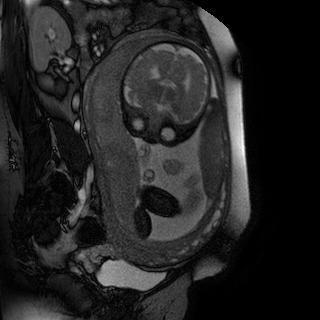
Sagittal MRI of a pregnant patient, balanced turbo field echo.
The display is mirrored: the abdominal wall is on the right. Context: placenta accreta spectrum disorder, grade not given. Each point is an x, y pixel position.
Paraspinal muscle: (19, 52).
Fetal brain: (138, 77).
Placenta: (101, 90).
Fetal face or neck: (182, 132).
Umbilical cord: (174, 167).
Maternal bladder: (114, 273).
Pubic bone: (159, 301).